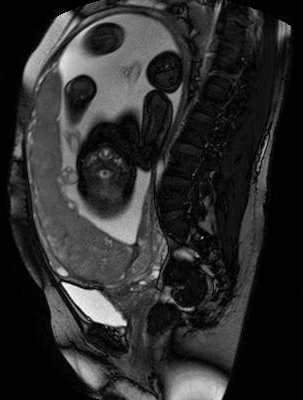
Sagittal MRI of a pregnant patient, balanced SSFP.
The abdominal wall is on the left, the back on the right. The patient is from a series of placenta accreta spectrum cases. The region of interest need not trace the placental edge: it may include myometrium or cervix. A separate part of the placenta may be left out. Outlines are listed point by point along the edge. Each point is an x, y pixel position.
{"placental region of interest": "outline 51,60 58,78 56,189 86,222 132,244 153,186 168,254 152,286 124,290 70,283 47,260 33,221 25,126 31,96"}
The region spans about 60% of the picture's height. It fills about 10% of the picture.